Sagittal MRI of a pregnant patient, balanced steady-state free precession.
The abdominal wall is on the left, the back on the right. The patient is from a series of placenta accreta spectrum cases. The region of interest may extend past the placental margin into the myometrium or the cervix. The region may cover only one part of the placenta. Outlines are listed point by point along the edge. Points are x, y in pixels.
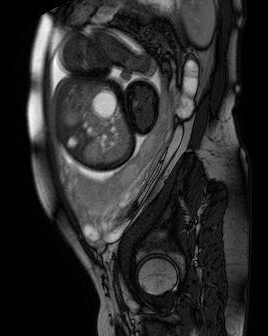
Position of the placental region of interest: outline 163,71 171,100 170,131 133,206 127,228 100,253 81,233 69,209 56,175 54,149 83,177 106,181 135,159 158,123.
From top to bottom the region covers roughly 55% of the picture. It takes up about 7% of the picture's area.